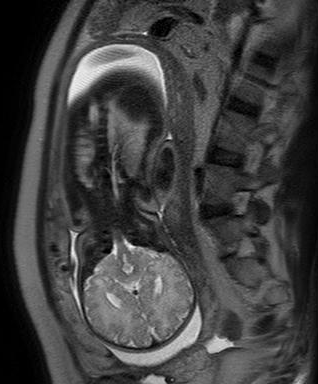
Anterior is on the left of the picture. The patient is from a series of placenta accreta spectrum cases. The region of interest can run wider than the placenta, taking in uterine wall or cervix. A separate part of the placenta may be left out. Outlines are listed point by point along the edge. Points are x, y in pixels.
MRI of the pelvis in pregnancy, sagittal plane.
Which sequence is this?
Single-shot turbo spin echo.
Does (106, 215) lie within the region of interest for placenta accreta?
No, it is outside.
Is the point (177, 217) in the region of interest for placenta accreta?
Yes.
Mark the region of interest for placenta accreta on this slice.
Region of interest for placenta accreta: outline (179, 193) (188, 198) (214, 287) (215, 322) (209, 336) (204, 344) (163, 369) (150, 370) (138, 377) (97, 373) (83, 357) (66, 328) (53, 297) (44, 228) (52, 202) (55, 196) (58, 214) (67, 228) (68, 283) (82, 323) (95, 341) (122, 365) (146, 368) (156, 367) (178, 358) (200, 337) (203, 316) (197, 296) (196, 279) (187, 257) (164, 219) (170, 202).